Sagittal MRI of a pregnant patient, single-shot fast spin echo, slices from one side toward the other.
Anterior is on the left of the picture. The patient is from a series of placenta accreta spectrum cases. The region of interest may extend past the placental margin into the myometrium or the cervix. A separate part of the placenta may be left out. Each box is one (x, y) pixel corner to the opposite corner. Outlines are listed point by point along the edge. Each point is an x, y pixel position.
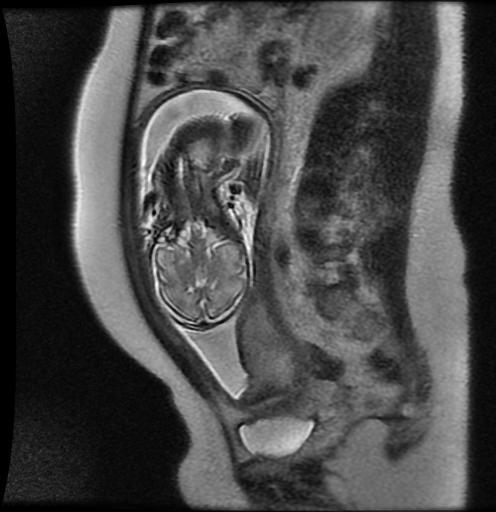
Image 1: region of interest for placenta accreta, box (239, 289) to (304, 413).
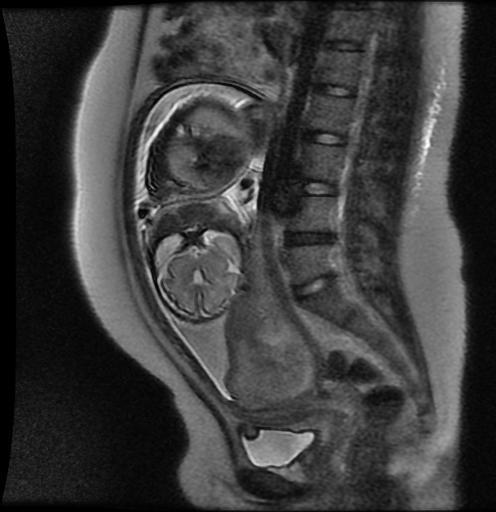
Image 2: region of interest, outline 265,218 286,295 321,357 321,377 354,387 361,398 357,428 281,426 239,413 229,386 227,328 251,281.
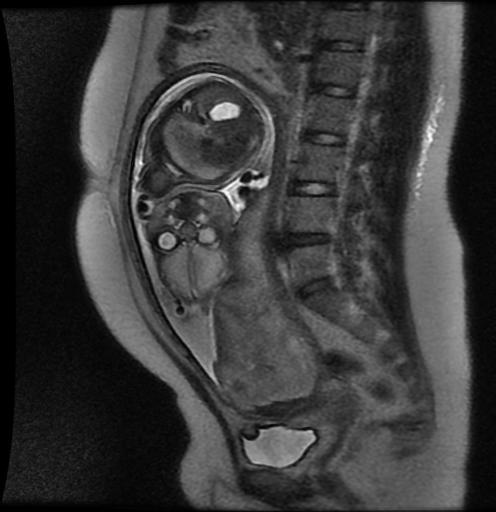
Image 3: region of interest, outline 268,187 281,188 269,234 273,269 319,348 324,376 313,402 282,419 249,418 230,402 219,379 214,319 220,295 239,279 241,214.
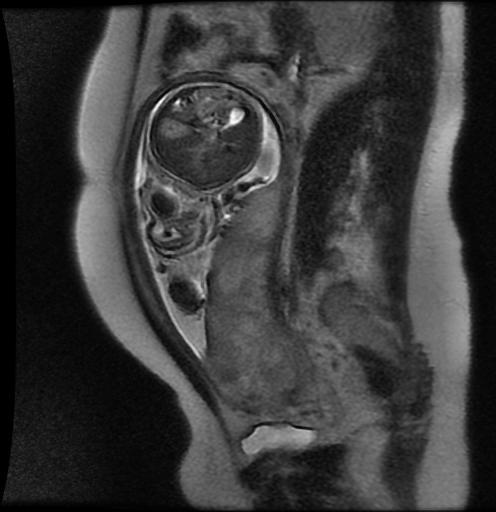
Image 4: region of interest, box (205, 180) to (314, 413).
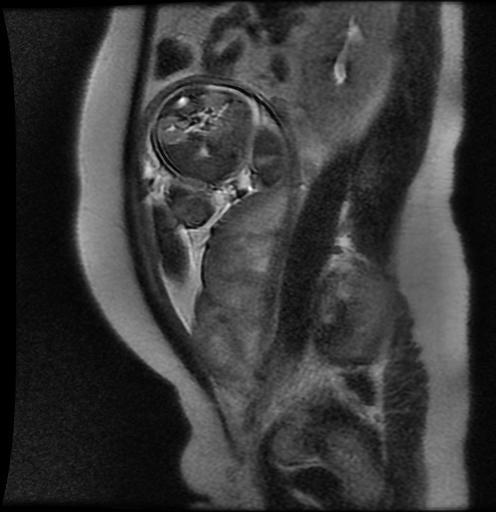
Image 5: region of interest, box (195, 181) to (296, 391).
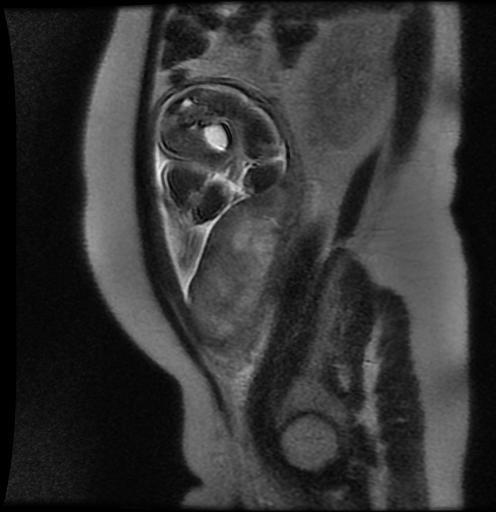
Image 6: region of interest, outline 296,180 302,186 265,321 254,349 231,364 198,336 190,285 231,205.
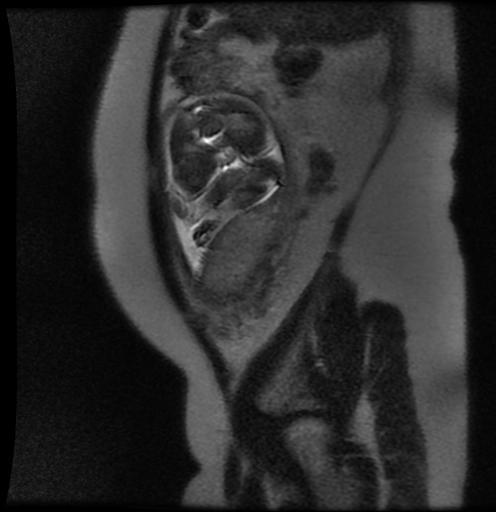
Image 7: region of interest, outline 289,187 298,187 268,272 245,302 213,305 199,287 226,226.